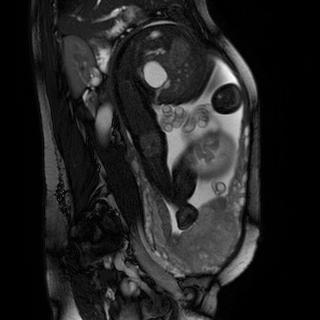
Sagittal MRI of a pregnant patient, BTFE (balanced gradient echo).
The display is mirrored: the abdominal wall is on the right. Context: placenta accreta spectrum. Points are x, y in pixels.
Fetal trunk: (191, 77) and (169, 97).
Amniotic fluid: (231, 124).
Fetal limb: (150, 137).
Placenta: (206, 221) and (176, 245).